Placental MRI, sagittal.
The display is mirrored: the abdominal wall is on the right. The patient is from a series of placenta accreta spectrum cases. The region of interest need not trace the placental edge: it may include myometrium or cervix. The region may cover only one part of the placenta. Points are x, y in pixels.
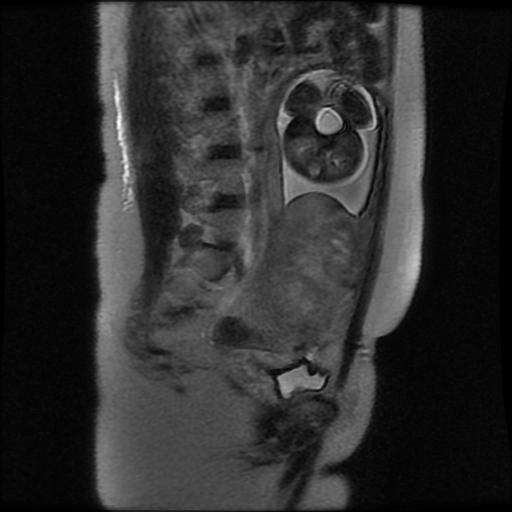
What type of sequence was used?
Single-shot turbo spin echo (ssh-TSE).
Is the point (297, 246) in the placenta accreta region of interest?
Yes, it is inside.
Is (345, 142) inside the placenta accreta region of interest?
No.
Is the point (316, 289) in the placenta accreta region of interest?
Yes.